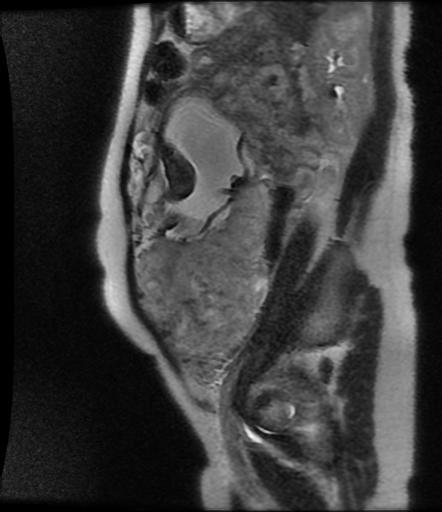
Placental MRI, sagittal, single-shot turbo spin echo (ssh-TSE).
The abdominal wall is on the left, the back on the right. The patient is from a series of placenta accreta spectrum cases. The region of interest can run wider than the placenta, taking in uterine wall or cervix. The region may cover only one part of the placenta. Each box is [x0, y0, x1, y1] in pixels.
The placental region of interest fills about 7% of the picture.
{"placental region of interest": "box [132, 181, 269, 379]"}